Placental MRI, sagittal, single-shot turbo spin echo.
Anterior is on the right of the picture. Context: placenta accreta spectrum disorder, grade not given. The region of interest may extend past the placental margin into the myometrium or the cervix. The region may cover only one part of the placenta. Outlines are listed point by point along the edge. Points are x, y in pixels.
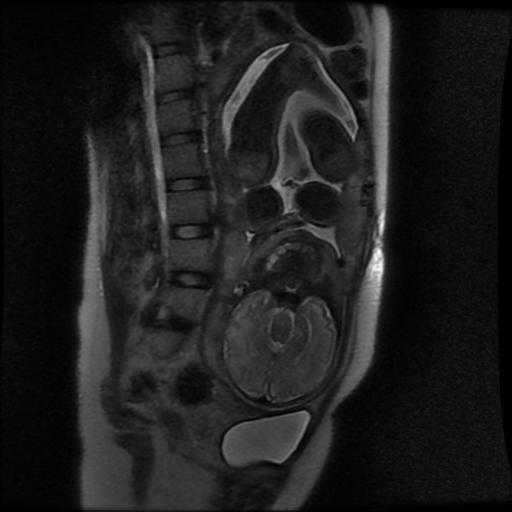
The placenta accreta region of interest fills about 2% of the picture.
Placenta accreta region of interest: outline 217,118 212,121 209,144 222,210 218,277 209,305 201,343 210,370 228,386 217,339 228,298 240,268 245,235 237,191 223,157.